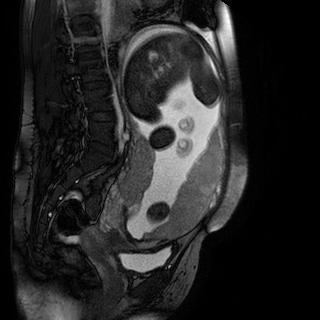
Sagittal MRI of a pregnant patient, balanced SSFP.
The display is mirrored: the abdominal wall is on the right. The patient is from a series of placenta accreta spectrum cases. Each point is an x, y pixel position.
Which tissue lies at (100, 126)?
Maternal vertebral body.
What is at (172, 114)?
Amniotic fluid.
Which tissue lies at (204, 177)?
Placenta.
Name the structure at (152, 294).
Pubic bone.
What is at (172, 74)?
Fetal trunk.